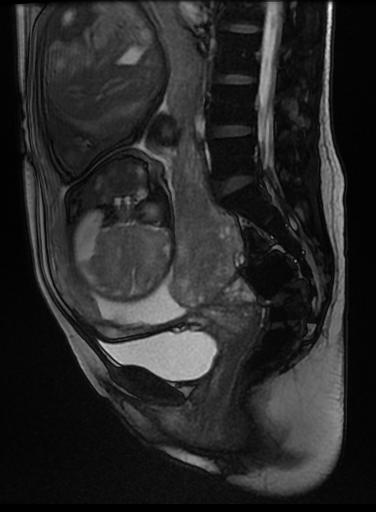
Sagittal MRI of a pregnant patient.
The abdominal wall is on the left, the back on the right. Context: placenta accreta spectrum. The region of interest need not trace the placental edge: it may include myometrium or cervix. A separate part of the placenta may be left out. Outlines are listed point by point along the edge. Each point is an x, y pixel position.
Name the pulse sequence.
Balanced turbo field echo.
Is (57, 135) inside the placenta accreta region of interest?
No.
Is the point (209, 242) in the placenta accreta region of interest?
Yes.
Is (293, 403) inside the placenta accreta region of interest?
No.
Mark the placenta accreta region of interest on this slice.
Placenta accreta region of interest: outline 164,2 173,5 205,62 193,127 217,203 239,223 245,248 241,269 223,288 218,306 258,303 259,307 256,331 243,342 224,338 203,313 178,303 171,287 177,247 173,177 183,134 171,102 173,58 161,23.